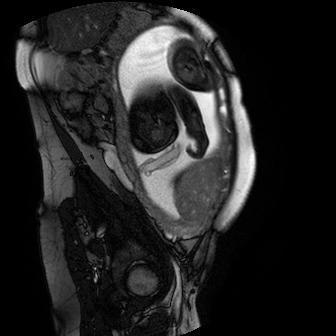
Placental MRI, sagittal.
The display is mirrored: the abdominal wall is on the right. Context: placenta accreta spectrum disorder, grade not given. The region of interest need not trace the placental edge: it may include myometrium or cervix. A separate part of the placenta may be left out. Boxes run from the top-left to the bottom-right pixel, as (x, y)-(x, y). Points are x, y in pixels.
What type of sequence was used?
BTFE (balanced gradient echo).
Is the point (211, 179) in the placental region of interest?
Yes, it lies within the region.
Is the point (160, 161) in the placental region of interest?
No, it is outside.
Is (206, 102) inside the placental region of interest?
No, it is outside.
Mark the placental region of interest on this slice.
Placental region of interest: box (175, 159)-(230, 229).